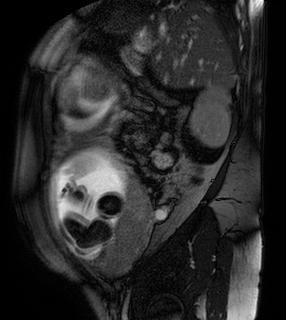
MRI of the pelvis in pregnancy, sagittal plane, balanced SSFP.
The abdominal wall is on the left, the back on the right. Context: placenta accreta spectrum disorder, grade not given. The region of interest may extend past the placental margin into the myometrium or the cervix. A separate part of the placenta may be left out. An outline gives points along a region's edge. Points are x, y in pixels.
Placenta accreta region of interest: outline 134,170 143,188 154,226 146,245 130,269 117,279 104,278 81,264 78,255 90,261 97,260 109,244 126,209 126,184 129,171.
- The region takes up about 4% of the picture's area.